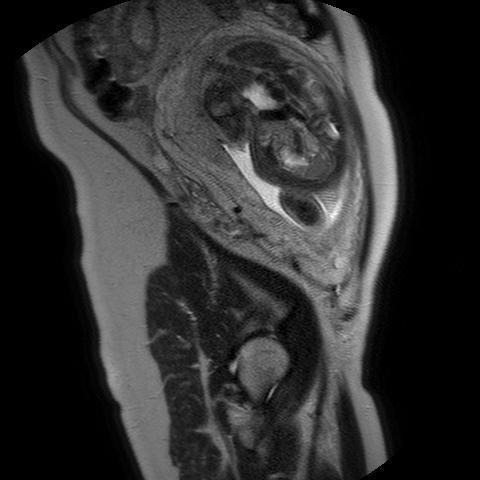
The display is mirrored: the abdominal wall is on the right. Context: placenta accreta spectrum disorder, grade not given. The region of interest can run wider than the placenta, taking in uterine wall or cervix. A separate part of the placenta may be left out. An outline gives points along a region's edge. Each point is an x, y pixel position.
Sagittal MRI of the gravid uterus, single-shot TSE.
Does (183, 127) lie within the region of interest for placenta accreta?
Yes, it is inside.
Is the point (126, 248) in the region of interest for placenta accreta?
No.
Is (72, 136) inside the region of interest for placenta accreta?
No, it is outside.
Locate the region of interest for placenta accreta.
Region of interest for placenta accreta: outline 208,32 167,72 159,102 162,140 177,169 194,182 244,183 205,124 196,92 210,55 224,43 223,35.